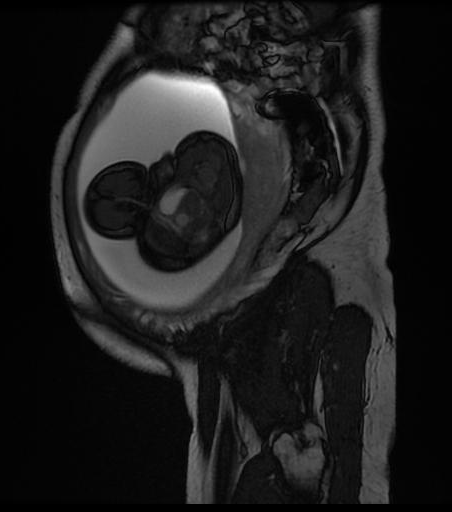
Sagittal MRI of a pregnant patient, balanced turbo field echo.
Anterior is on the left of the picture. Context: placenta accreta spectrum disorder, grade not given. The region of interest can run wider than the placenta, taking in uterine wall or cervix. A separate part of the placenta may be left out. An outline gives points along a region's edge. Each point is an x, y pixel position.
Region of interest for placenta accreta: outline (226, 80) (256, 88) (256, 103) (263, 115) (282, 121) (292, 158) (290, 189) (276, 224) (251, 251) (247, 276) (229, 307) (215, 317) (179, 329) (161, 314) (187, 311) (203, 301) (232, 263) (242, 237) (244, 158).
The region spans about 50% of the picture's height. It takes up about 4% of the picture's area.